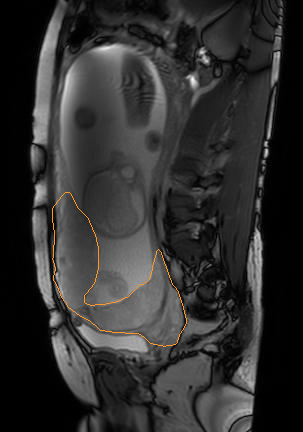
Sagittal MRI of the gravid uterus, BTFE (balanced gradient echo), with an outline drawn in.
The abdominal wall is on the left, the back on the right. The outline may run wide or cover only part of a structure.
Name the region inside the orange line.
The placental region of interest. It fills about 6% of the picture.